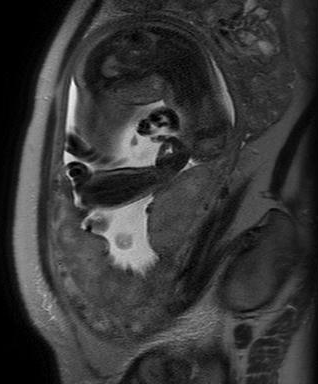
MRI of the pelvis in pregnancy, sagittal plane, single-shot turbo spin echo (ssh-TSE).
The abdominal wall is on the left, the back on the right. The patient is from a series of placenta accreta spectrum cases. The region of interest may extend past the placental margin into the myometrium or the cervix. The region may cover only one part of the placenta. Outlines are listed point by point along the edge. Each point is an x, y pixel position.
{"placental region of interest": "outline 236,155 210,217 188,252 167,319 147,338 137,340 118,341 92,328 62,293 49,260 47,220 55,173 70,185 83,232 100,240 113,269 144,287 151,270 160,264 151,232 155,197 196,167"}
The region fills about 12% of the picture. From top to bottom the region covers roughly 50% of the picture.